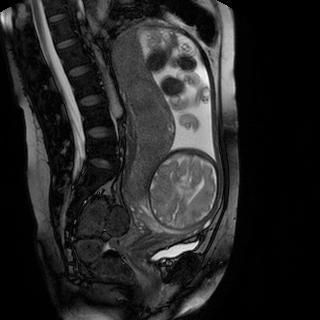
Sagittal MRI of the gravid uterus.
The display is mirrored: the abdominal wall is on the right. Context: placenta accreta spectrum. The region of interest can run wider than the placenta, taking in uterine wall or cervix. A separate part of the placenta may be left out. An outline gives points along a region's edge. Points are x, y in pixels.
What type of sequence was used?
BTFE (balanced gradient echo).
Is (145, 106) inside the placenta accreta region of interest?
Yes.
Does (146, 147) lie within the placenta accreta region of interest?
Yes, it is inside.
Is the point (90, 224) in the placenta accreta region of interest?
No.
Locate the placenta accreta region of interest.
Placenta accreta region of interest: outline 133,26 115,36 110,51 113,76 125,115 120,185 131,220 129,231 112,239 120,250 137,257 183,237 182,234 169,235 152,230 142,216 138,204 146,194 154,164 166,152 173,137 173,120 164,97 141,60 136,27.